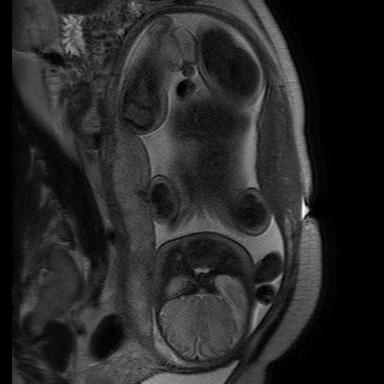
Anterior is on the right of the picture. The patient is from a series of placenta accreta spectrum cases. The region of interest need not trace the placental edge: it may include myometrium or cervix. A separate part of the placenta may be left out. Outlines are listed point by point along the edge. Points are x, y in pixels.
MRI of the pelvis in pregnancy, sagittal plane, single-shot fast spin echo.
From top to bottom the placenta accreta region of interest covers roughly 65% of the picture. It is at most about 20% as thick as it is long.
{"placenta accreta region of interest": "outline 123,128 106,128 102,165 117,232 118,293 130,342 109,353 101,364 134,380 160,369 149,339 152,232 145,189 147,156"}